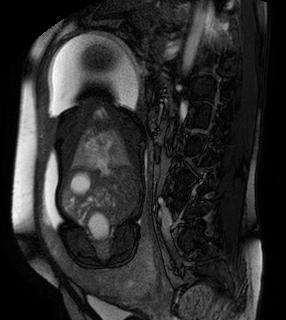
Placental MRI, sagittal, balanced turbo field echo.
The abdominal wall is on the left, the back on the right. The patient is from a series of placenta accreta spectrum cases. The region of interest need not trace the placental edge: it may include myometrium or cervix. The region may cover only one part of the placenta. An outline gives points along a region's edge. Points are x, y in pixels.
Position of the region of interest for placenta accreta: outline 152,193 154,229 171,290 162,311 147,313 86,291 67,277 48,247 40,217 42,211 49,218 54,232 78,267 121,267 135,256 140,246 143,236 143,209.
Measurements: From top to bottom the region covers roughly 40% of the picture.